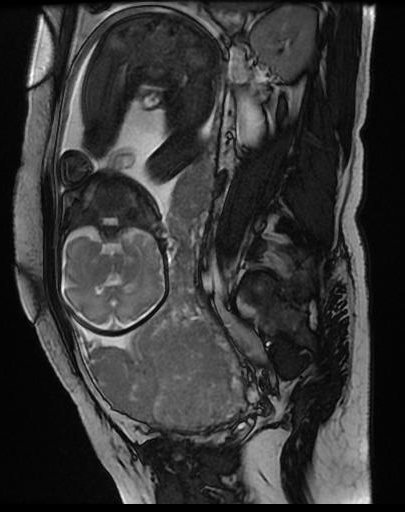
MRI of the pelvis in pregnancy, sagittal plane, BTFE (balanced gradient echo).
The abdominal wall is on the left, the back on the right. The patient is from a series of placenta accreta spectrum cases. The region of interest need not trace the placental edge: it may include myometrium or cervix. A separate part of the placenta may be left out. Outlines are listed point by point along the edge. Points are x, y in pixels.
Position of the placental region of interest: outline 216,146 197,282 243,374 243,398 224,426 181,432 148,425 110,405 87,359 96,345 125,349 165,308 175,286 174,190 193,162.
- At its thickest the region measures about 40% of its long extent.
- From top to bottom the region covers roughly 55% of the picture.